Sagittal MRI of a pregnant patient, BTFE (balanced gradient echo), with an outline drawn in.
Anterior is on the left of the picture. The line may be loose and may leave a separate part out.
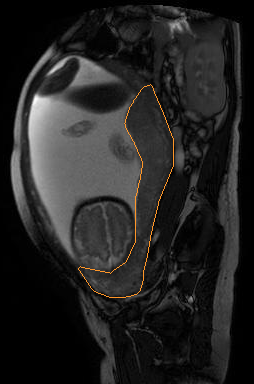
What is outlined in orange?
The region of interest for placenta accreta. At its thickest the region measures about 15% of its long extent. It fills about 6% of the picture.